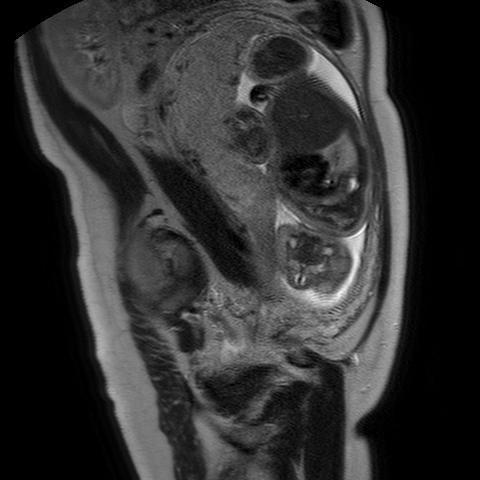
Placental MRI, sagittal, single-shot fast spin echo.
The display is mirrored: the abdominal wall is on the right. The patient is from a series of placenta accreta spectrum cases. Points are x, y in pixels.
Fetal trunk: (324, 119) and (305, 171).
Fetal limb: (262, 132).
Placenta: (231, 184).
Hip or thigh muscle: (231, 396).
Subcutaneous fat: (144, 414).